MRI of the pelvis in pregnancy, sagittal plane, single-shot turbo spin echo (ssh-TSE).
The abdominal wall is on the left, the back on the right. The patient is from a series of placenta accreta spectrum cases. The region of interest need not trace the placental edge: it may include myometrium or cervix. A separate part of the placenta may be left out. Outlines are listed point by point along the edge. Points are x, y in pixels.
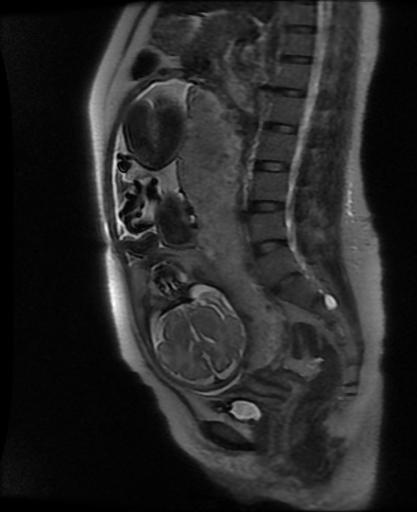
Position of the placental region of interest: outline 208,78 247,119 239,201 263,287 283,320 281,350 272,366 293,371 307,382 274,404 232,390 239,387 247,359 247,320 223,289 200,244 204,220 188,194 179,160 187,138 191,89.
- The region fills about 7% of the picture.